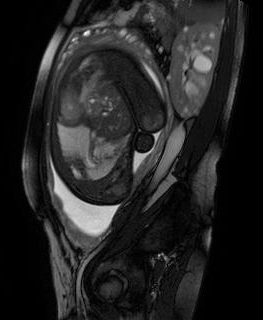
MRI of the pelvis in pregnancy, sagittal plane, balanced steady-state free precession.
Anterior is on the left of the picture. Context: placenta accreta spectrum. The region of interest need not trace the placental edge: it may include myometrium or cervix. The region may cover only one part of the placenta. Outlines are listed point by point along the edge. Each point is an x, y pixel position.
Measurements: The placenta accreta region of interest spans about 30% of the picture's height.
Placenta accreta region of interest: outline 48,157 51,172 51,188 53,193 59,197 62,203 62,210 64,215 71,220 81,232 84,233 93,236 99,236 106,229 100,236 95,246 91,249 85,248 73,239 64,229 62,222 54,207 49,191 47,169.